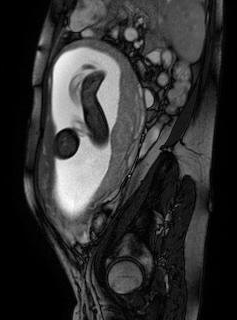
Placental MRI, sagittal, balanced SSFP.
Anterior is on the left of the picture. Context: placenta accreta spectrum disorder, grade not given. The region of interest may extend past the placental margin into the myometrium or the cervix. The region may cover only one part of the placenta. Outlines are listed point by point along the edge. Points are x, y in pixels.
- At its thickest the region of interest for placenta accreta measures about 20% of its long extent.
- It fills about 5% of the picture.
Position of the region of interest for placenta accreta: outline 84,38 101,38 122,53 142,87 144,105 141,145 132,165 113,198 103,203 90,216 89,203 98,192 109,167 111,134 117,122 121,99 121,68 116,58 95,46 82,45 63,49.